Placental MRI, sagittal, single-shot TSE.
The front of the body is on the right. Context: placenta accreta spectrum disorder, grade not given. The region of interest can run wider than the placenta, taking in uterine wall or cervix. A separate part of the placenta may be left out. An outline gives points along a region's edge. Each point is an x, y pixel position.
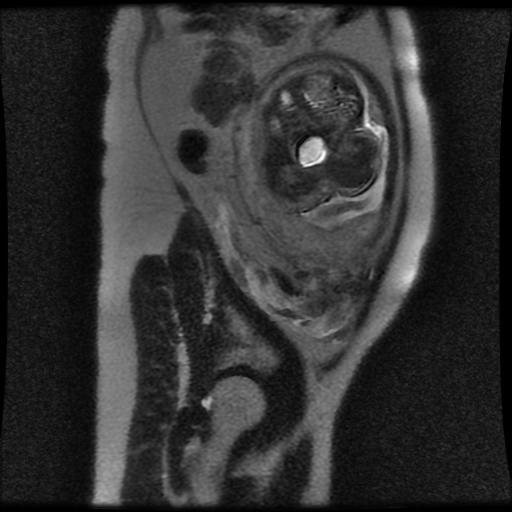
Placenta accreta region of interest: outline (246, 186) (239, 189) (261, 238) (316, 283) (339, 288) (361, 272) (380, 241) (385, 213) (331, 226) (265, 204).
The region fills about 3% of the picture.